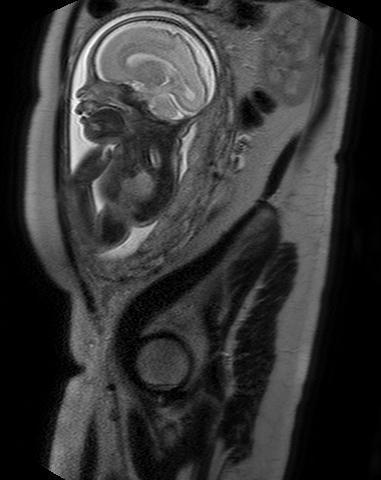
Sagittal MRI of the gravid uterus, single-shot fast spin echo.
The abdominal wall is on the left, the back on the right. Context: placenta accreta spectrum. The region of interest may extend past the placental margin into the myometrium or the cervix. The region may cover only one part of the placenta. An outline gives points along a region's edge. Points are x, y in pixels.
The placental region of interest spans about 45% of the picture's height.
{"placental region of interest": "outline 227,57 234,95 231,149 205,200 197,228 186,247 168,264 146,278 119,282 171,209 188,175 194,143 220,93"}